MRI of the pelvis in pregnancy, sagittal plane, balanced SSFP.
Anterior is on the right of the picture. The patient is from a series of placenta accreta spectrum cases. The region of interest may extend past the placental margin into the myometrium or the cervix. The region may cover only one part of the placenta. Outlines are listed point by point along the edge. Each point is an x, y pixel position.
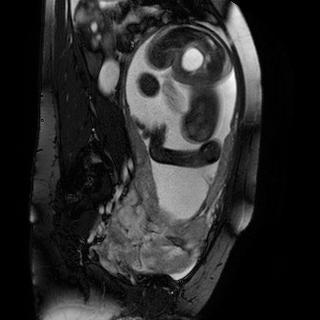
- The placental region of interest fills about 8% of the picture.
- It spans about 45% of the picture's height.
Placental region of interest: outline (131, 124) (129, 126) (137, 155) (134, 178) (102, 242) (101, 256) (151, 272) (182, 270) (194, 259) (212, 221) (226, 175) (232, 141) (229, 135) (216, 175) (200, 206) (182, 222) (170, 219) (158, 207) (144, 144) (136, 127).